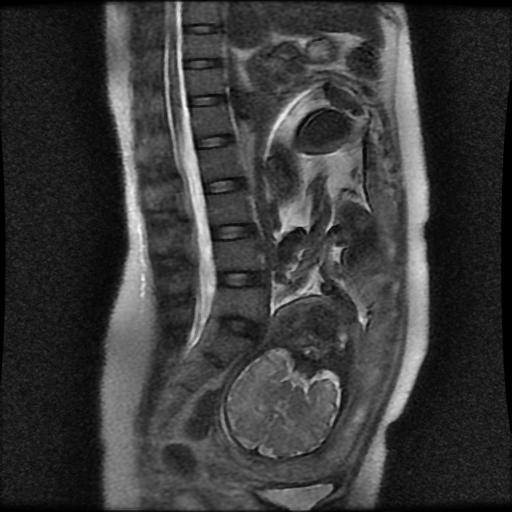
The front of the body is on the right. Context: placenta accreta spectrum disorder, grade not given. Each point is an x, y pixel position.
MRI of the pelvis in pregnancy, sagittal plane, single-shot turbo spin echo.
Position of the fetal face or neck: (321, 322).
Position of the subcutaneous fat: (128, 378).
Position of the fetal brain: (271, 393) and (309, 421).
Position of the rectum or sigmoid colon: (182, 461).